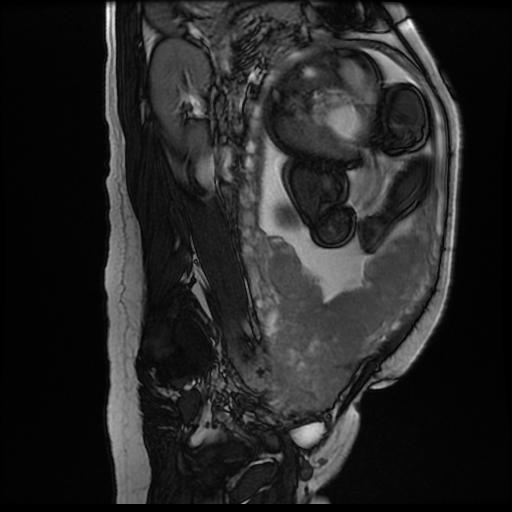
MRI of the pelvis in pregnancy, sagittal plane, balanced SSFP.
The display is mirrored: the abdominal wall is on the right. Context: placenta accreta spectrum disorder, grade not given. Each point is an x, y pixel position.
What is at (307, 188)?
Fetal limb.
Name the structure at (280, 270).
Placenta.
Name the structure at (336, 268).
Amniotic fluid.
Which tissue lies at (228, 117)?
Maternal bowel.
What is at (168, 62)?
Maternal kidney.